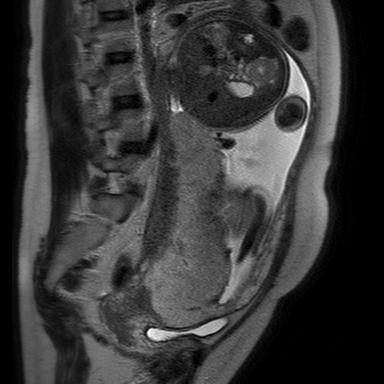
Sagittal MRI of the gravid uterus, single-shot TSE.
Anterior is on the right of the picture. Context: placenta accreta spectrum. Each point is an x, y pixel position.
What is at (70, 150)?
Paraspinal muscle.
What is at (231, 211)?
Fetal limb.
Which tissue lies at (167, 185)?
Myometrium.
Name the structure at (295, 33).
Maternal bowel.